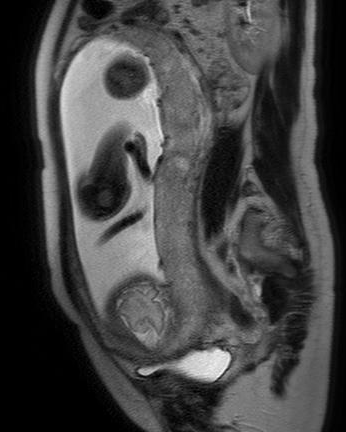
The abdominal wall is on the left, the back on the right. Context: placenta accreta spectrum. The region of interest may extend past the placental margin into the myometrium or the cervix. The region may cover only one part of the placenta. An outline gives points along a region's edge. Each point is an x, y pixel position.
Sagittal MRI of the gravid uterus, single-shot turbo spin echo (ssh-TSE).
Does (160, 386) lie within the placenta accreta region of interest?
No, it lies outside the region.
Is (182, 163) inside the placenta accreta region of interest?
Yes.
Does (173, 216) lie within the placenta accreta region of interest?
Yes, it is inside.
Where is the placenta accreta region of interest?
Placenta accreta region of interest: outline (129, 22) (154, 26) (182, 38) (200, 71) (211, 110) (212, 139) (196, 201) (199, 249) (212, 308) (206, 332) (183, 354) (163, 354) (179, 314) (162, 261) (156, 222) (157, 173) (167, 138) (158, 71) (144, 50) (99, 28).